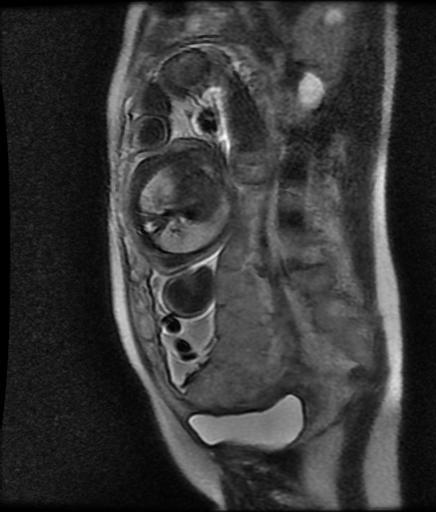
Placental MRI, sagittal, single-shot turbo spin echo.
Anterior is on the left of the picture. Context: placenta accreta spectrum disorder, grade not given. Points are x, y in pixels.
Maternal kidney: (328, 43) and (311, 88).
Iliopsoas muscle: (316, 138).
Placenta: (233, 328).
Maternal bladder: (286, 421).